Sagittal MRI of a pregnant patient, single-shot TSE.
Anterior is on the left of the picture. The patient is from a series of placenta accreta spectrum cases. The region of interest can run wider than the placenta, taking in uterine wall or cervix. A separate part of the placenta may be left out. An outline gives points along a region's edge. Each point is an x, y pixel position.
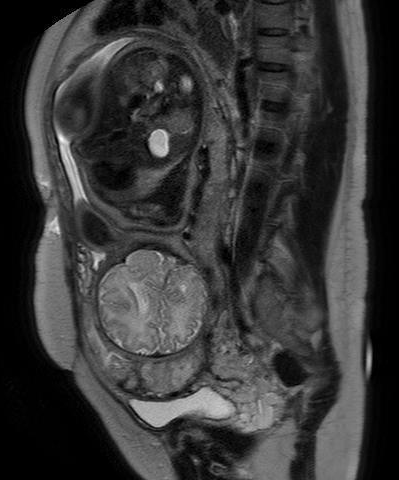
Measurements: The placental region of interest spans about 65% of the picture's height.
Position of the placental region of interest: outline 212,83 227,131 226,173 213,248 235,334 251,367 239,390 230,395 208,385 173,396 135,396 102,367 86,341 80,305 86,263 91,312 116,354 136,362 154,362 179,356 200,340 211,321 215,302 193,239 208,187.